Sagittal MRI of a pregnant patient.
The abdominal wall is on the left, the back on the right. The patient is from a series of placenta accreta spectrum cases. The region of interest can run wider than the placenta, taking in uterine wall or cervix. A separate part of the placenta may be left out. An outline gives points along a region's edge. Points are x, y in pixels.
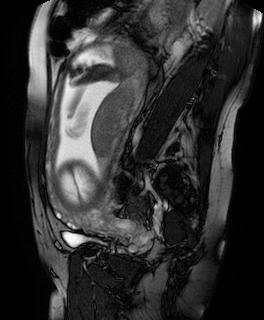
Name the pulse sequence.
BTFE (balanced gradient echo).
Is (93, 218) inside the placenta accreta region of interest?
No, it is outside.
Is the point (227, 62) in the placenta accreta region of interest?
No.
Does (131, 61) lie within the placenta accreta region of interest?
Yes, it is inside.
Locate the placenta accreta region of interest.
Placenta accreta region of interest: outline 121,37 144,53 148,75 144,101 116,172 105,179 92,144 92,128 98,109 122,82 115,56 115,42.